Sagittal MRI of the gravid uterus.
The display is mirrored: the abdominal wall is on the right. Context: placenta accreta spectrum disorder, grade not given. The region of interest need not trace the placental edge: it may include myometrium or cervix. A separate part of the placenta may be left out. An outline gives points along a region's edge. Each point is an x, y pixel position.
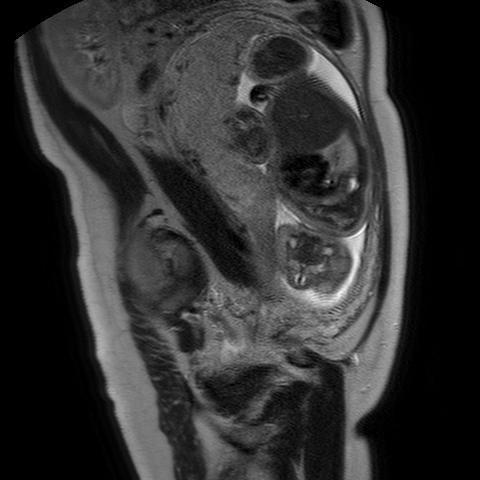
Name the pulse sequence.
Single-shot fast spin echo.
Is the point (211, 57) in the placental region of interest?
Yes, it is inside.
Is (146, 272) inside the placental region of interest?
No, it lies outside the region.
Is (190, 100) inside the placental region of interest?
Yes.
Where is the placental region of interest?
Placental region of interest: outline 248,9 228,9 204,21 184,43 166,69 161,109 176,150 220,199 252,252 260,280 268,284 273,275 269,185 236,153 226,128 244,44 259,32 289,27 280,16.